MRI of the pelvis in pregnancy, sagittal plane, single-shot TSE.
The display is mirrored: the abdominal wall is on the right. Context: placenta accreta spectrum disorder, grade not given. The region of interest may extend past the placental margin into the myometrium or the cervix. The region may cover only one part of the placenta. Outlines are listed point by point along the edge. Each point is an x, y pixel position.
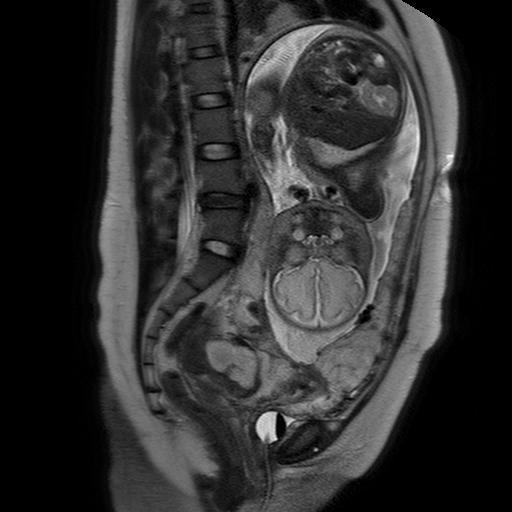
The region of interest for placenta accreta fills about 8% of the picture.
{"region of interest for placenta accreta": "outline 250,160 246,181 249,217 241,260 222,279 219,298 203,313 187,341 189,380 243,411 272,410 300,418 324,418 346,409 379,367 391,331 417,202 403,203 386,272 371,308 354,330 326,345 316,362 299,364 286,359 273,343 265,318 262,287 269,200"}